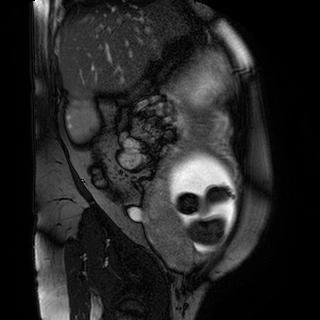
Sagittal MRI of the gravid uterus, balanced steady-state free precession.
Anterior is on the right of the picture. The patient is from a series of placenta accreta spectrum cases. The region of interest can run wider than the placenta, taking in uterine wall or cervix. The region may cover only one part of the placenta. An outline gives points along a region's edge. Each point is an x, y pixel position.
Position of the placenta accreta region of interest: outline (166, 163) (158, 169) (143, 197) (143, 225) (148, 243) (162, 262) (173, 269) (190, 272) (212, 253) (196, 250) (171, 208) (165, 182).
Measurements: The region takes up about 3% of the picture's area. It spans about 35% of the picture's height.